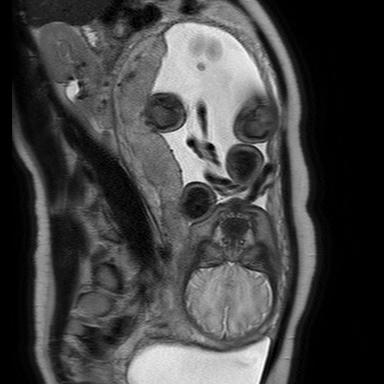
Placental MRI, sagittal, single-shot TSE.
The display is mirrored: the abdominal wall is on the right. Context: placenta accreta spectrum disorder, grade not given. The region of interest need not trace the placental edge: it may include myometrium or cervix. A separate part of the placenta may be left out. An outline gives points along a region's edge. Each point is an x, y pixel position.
The region of interest for placenta accreta spans about 80% of the picture's height.
Position of the region of interest for placenta accreta: outline 160,32 143,37 119,69 113,110 130,176 170,246 170,263 150,305 144,335 193,343 177,295 185,234 177,208 179,168 160,137 144,124 147,92 165,48.